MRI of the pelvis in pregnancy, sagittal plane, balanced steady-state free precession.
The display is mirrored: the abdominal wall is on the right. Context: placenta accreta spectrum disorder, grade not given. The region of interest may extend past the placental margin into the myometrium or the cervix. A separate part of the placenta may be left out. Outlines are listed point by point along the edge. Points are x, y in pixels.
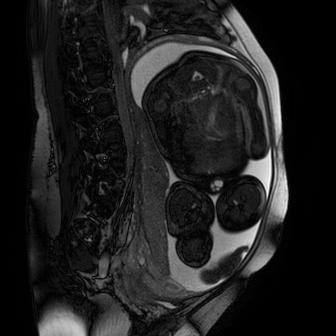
The placenta accreta region of interest fills about 5% of the picture. It is at most about 25% as thick as it is long.
Position of the placenta accreta region of interest: outline 139,107 130,107 138,158 136,229 123,256 125,289 132,302 143,304 191,292 175,283 167,270 163,207 168,174.